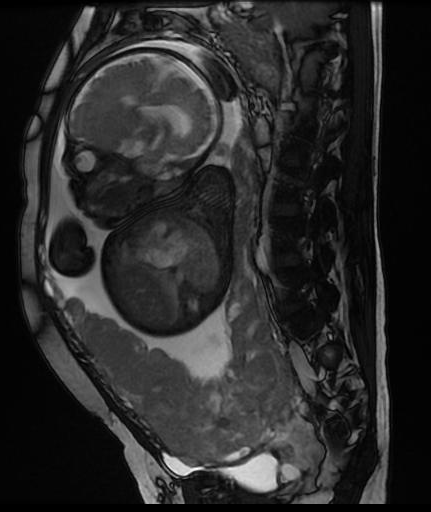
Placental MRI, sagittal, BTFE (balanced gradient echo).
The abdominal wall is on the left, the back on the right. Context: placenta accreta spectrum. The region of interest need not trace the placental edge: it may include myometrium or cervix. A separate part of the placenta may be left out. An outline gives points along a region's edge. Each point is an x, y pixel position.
Measurements: The region of interest for placenta accreta fills about 13% of the picture. It spans about 70% of the picture's height.
Position of the region of interest for placenta accreta: outline 248,123 263,164 251,258 303,380 304,410 322,450 312,479 275,455 222,467 177,458 100,379 76,344 61,297 131,334 148,355 167,354 197,386 224,376 232,362 226,299 235,253 235,156.